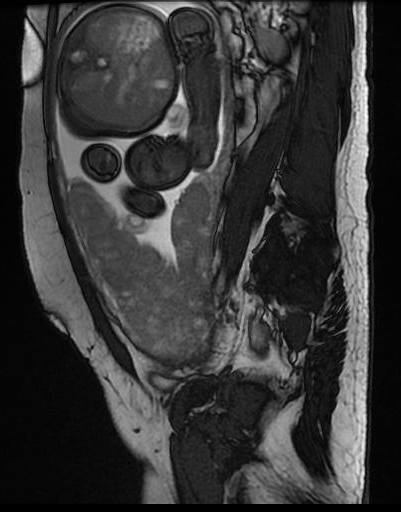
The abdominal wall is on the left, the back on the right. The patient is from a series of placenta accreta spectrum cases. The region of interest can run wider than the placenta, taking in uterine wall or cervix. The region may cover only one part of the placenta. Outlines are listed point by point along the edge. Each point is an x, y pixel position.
Placental MRI, sagittal, balanced turbo field echo.
Position of the region of interest for placenta accreta: outline (202, 173) (218, 192) (211, 349) (195, 363) (170, 365) (131, 343) (101, 305) (68, 222) (66, 199) (74, 180) (90, 187) (114, 209) (120, 232) (153, 249) (174, 278) (180, 271) (172, 214).
The region spans about 40% of the picture's height. It takes up about 8% of the picture's area.